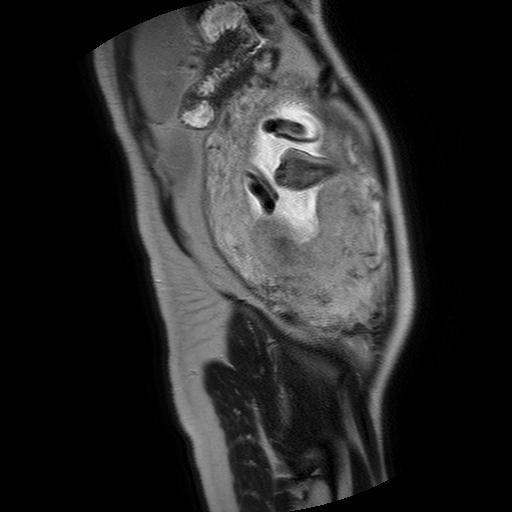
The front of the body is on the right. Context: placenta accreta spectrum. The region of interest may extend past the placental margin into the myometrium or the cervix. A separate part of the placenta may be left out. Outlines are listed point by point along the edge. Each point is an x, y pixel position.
Placental MRI, sagittal, single-shot fast spin echo.
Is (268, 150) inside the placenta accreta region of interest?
No, it lies outside the region.
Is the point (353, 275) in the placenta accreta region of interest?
Yes, it is inside.
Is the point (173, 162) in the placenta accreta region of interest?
No, it lies outside the region.
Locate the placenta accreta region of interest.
Placenta accreta region of interest: outline 348,180 325,189 319,224 306,240 293,238 278,219 254,225 264,292 282,322 331,330 370,325 385,312 377,201 367,184.